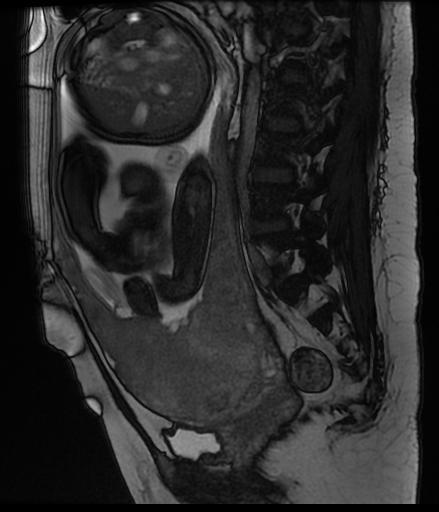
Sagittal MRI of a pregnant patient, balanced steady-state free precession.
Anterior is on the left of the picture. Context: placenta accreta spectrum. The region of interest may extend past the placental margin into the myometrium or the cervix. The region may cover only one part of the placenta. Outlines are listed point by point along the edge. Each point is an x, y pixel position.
- The placental region of interest takes up about 11% of the picture's area.
Position of the placental region of interest: outline (220, 107) (248, 278) (298, 404) (276, 433) (258, 442) (186, 427) (138, 401) (113, 374) (52, 256) (57, 228) (82, 278) (113, 316) (149, 319) (170, 332) (186, 326) (214, 250) (219, 199) (212, 144).